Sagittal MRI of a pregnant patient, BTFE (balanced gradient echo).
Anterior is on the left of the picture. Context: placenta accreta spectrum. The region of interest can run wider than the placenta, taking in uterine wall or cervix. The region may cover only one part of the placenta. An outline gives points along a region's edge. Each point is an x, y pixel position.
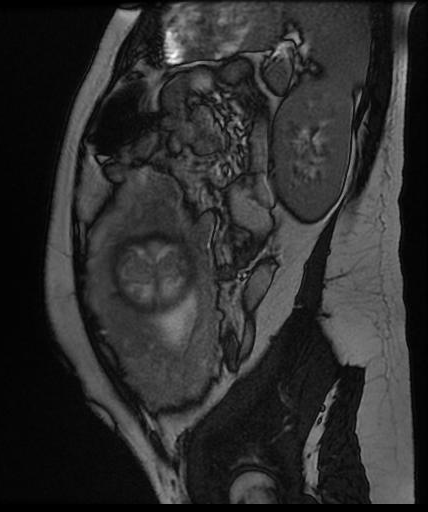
Measurements: The placenta accreta region of interest spans about 25% of the picture's height.
Position of the placenta accreta region of interest: outline 111,282 173,349 194,325 198,292 212,283 222,314 215,321 220,358 196,403 154,413 124,384 97,324 95,305.